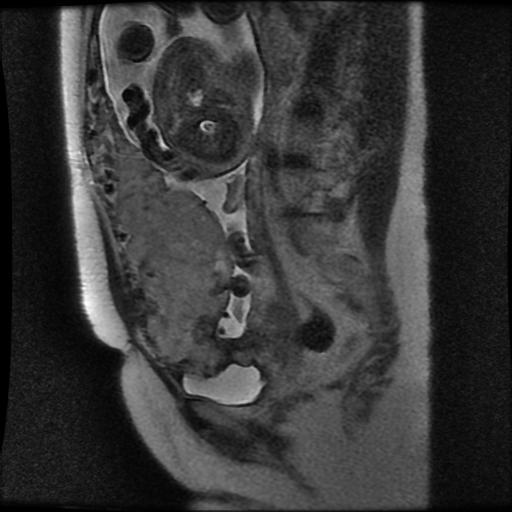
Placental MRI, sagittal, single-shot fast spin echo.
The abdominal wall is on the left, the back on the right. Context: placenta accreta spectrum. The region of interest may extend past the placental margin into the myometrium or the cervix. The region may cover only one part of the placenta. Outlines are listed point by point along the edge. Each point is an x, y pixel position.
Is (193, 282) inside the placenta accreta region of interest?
Yes.
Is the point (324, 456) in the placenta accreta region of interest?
No, it is outside.
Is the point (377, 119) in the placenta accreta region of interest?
No, it is outside.
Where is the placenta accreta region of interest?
Placenta accreta region of interest: outline 108,120 153,167 162,190 190,193 221,230 230,255 230,292 215,334 227,338 247,331 257,283 247,240 247,184 262,127 258,189 292,308 297,351 290,371 263,378 251,362 232,360 212,379 194,377 151,347 114,247 102,191 101,130.